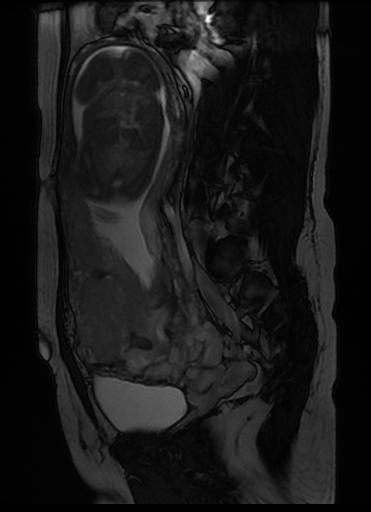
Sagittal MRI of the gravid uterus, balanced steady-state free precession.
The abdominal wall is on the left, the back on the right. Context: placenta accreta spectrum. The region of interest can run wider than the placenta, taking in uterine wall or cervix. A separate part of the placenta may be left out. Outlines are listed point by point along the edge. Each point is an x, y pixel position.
Position of the region of interest for placenta accreta: outline (60, 186) (80, 193) (98, 233) (145, 289) (157, 276) (156, 210) (170, 231) (192, 309) (237, 344) (256, 379) (207, 405) (174, 386) (93, 373) (79, 358) (72, 333).
The region fills about 11% of the picture.